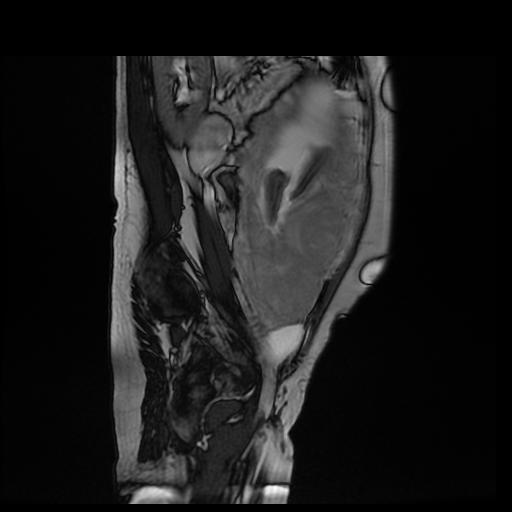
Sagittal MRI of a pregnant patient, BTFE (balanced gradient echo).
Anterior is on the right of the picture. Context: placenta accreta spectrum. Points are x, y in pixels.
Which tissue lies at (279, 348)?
Maternal bladder.
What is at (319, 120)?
Amniotic fluid.
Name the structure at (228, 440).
Femoral head.
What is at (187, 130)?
Maternal kidney.
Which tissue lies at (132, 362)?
Subcutaneous fat.